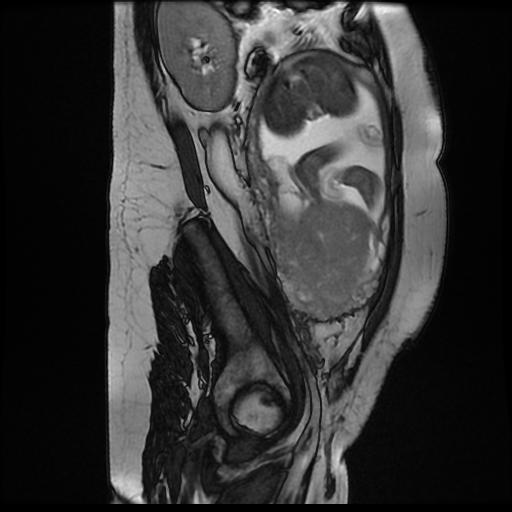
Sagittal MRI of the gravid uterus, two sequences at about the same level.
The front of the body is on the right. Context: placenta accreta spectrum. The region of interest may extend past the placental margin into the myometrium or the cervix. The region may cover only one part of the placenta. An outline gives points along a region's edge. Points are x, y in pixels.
Image 1, balanced steady-state free precession: placenta accreta region of interest, outline 252,155 247,157 254,191 285,295 295,311 325,320 356,310 372,294 383,270 386,210 380,226 356,206 345,203 313,202 304,214 286,162 278,156 267,160.
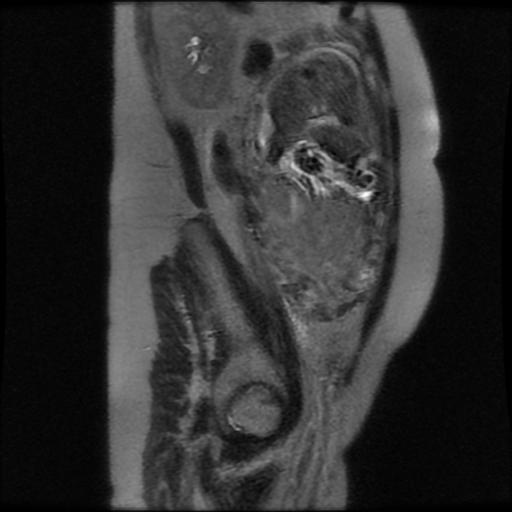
Image 2, single-shot turbo spin echo: region of interest, outline 252,140 247,183 283,288 295,308 310,315 350,310 368,295 383,258 386,185 367,204 346,192 315,196 266,168.